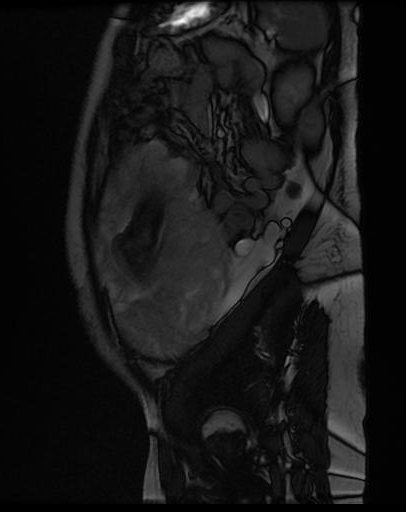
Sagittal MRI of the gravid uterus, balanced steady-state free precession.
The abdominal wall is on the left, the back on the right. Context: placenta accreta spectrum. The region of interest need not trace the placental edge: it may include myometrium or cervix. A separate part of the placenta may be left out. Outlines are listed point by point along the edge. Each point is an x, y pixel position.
Position of the region of interest for placenta accreta: outline (191, 179) (225, 233) (229, 267) (207, 324) (184, 351) (163, 360) (137, 349) (117, 312) (155, 284) (170, 205).
At its thickest the region measures about 40% of its long extent. It fills about 5% of the picture.